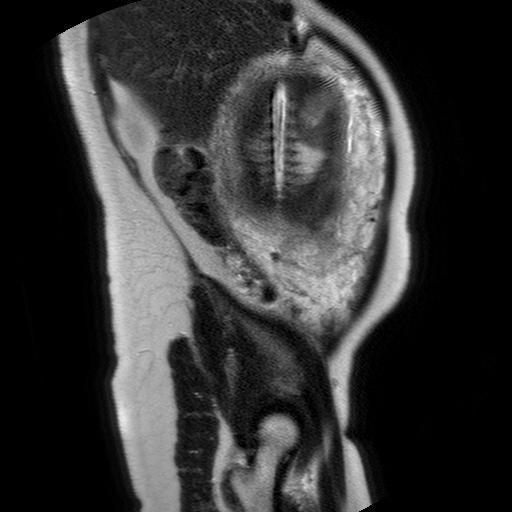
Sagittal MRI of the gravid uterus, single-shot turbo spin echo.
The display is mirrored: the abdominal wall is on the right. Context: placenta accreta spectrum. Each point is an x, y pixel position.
Maternal liver: (139, 65).
Subcutaneous fat: (152, 218), (147, 326) and (155, 380).
Placenta: (331, 291).
Hip or thigh muscle: (311, 409).
Gluteal muscle: (197, 427).